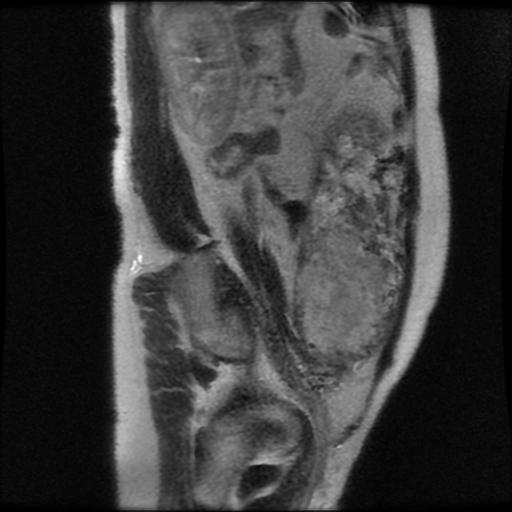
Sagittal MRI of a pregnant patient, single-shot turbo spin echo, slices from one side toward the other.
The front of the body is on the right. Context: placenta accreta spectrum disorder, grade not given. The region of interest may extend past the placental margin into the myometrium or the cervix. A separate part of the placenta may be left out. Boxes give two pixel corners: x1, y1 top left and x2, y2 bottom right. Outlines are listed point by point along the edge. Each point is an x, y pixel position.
Image 1: region of interest for placenta accreta, box x1=298 y1=175 x2=399 y2=369.
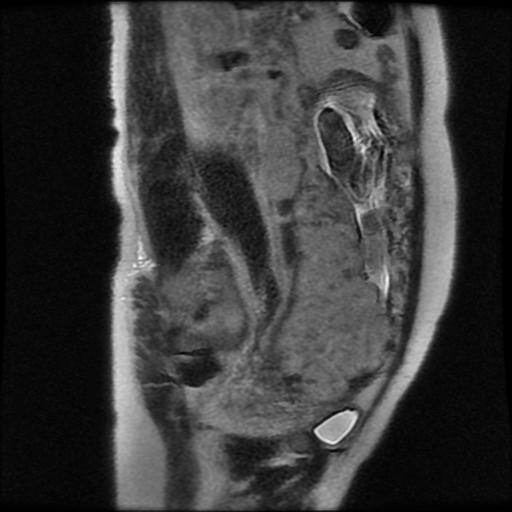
Image 2: region of interest, box x1=268 y1=165 x2=390 y2=408.
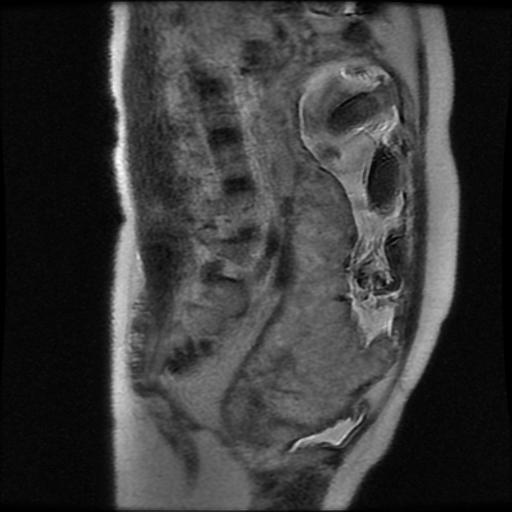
Image 3: region of interest, outline 303,162 290,188 284,293 224,410 254,451 278,450 346,418 392,358 383,336 358,348 350,305 340,297 347,289 342,266 356,232 348,200 329,175.
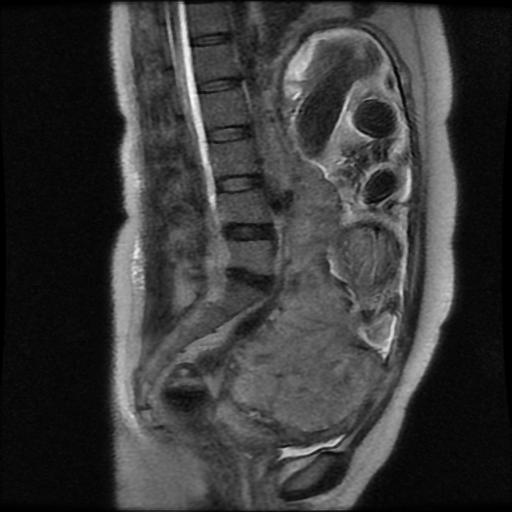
Image 4: region of interest, outline 297,156 295,186 285,198 291,203 280,220 284,245 276,295 234,361 217,405 226,433 247,449 304,447 350,431 383,384 385,359 355,333 346,294 322,261 336,206.
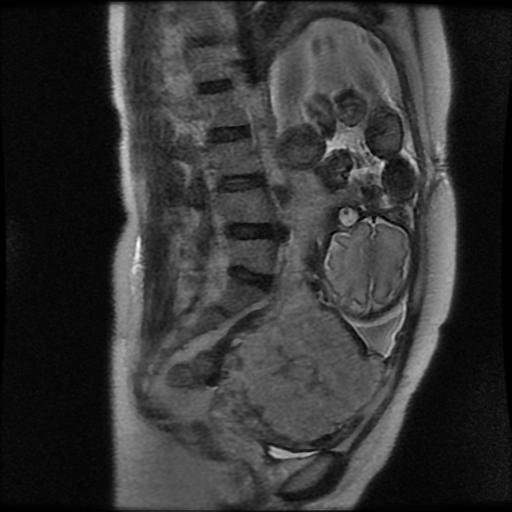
Image 5: region of interest, outline 299,169 290,175 294,224 286,263 263,316 244,331 226,363 214,411 228,425 274,444 310,449 345,434 375,396 385,366 383,356 364,355 359,335 314,286 312,251 327,223 328,203 311,173.
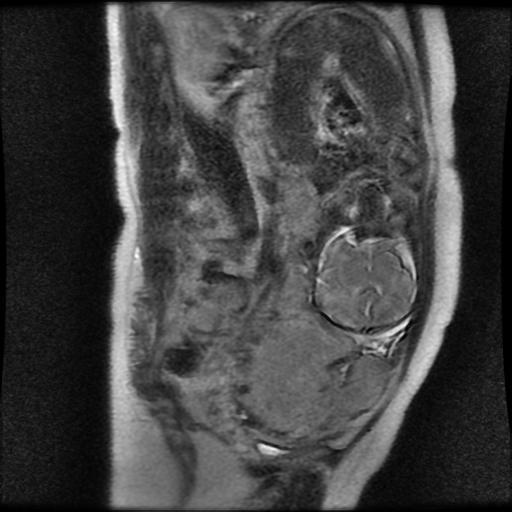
Image 6: region of interest, outline 288,170 279,175 283,256 243,352 235,413 256,437 289,447 335,435 358,419 376,400 393,362 376,350 357,360 344,334 313,310 303,241 312,231 314,202 309,183.
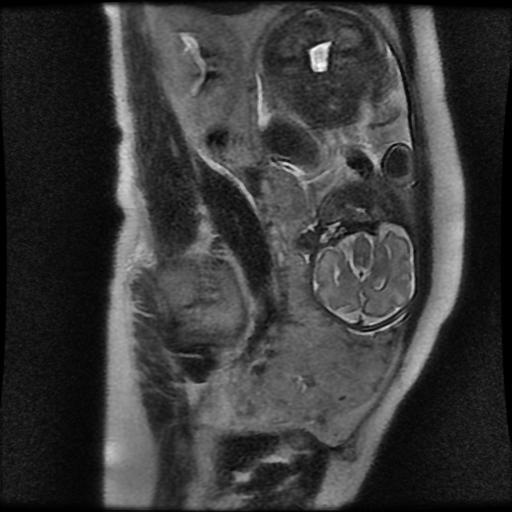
Image 7: region of interest, outline 280,169 263,169 257,186 274,266 271,320 229,381 232,404 250,425 323,419 365,403 390,363 401,328 356,338 323,314 306,256 293,250 308,198.
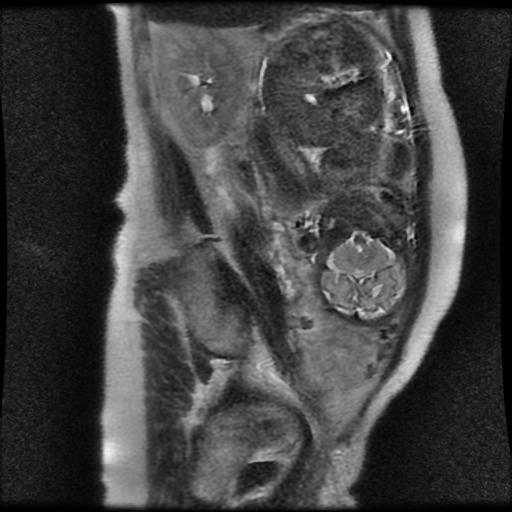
Image 8: region of interest, outline 269,201 280,295 309,382 323,393 348,389 364,379 386,342 368,327 348,327 325,312 308,260 289,247 283,218.
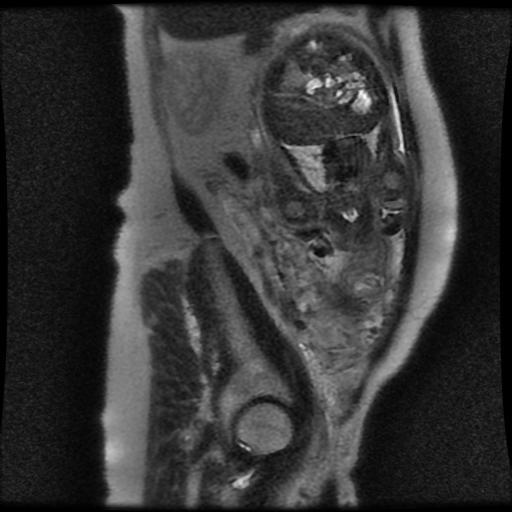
Image 9: region of interest, outline 257,205 264,241 279,267 286,302 303,340 325,365 358,356 372,337 373,321 331,294 303,251.